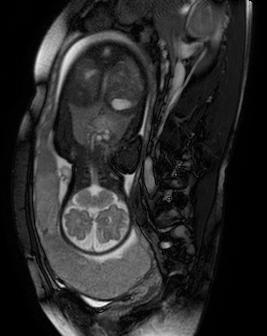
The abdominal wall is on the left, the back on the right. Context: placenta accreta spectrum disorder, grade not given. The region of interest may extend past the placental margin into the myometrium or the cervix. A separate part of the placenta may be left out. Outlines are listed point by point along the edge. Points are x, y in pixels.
Placental MRI, sagittal, balanced SSFP.
The placenta accreta region of interest takes up about 8% of the picture's area.
Position of the placenta accreta region of interest: outline (37, 134) (53, 165) (55, 197) (63, 240) (88, 260) (100, 262) (120, 258) (134, 246) (143, 232) (152, 246) (160, 271) (160, 280) (153, 295) (144, 299) (126, 294) (111, 299) (88, 297) (65, 285) (47, 262) (35, 233) (32, 201) (33, 151).